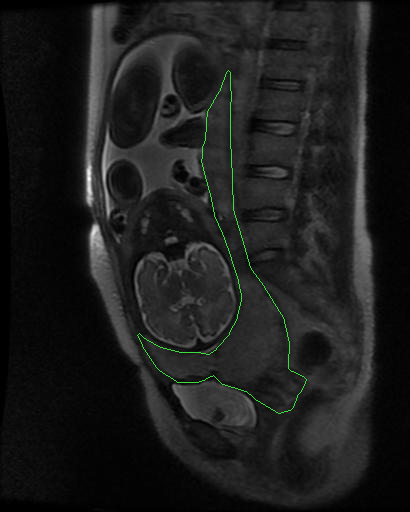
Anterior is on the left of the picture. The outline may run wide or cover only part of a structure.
Sagittal MRI of the gravid uterus, single-shot turbo spin echo (ssh-TSE), with an outline drawn in.
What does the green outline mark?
The region of interest for placenta accreta. At its thickest the region measures about 20% of its long extent. It fills about 6% of the picture.